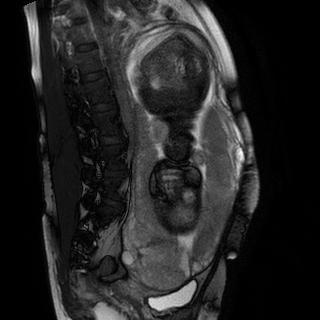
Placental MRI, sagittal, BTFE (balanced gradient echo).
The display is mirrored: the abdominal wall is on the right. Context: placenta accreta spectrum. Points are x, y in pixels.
{"maternal vertebral body": "(82, 33)", "placenta": "(218, 220) and (170, 268)", "maternal bladder": "(160, 302)"}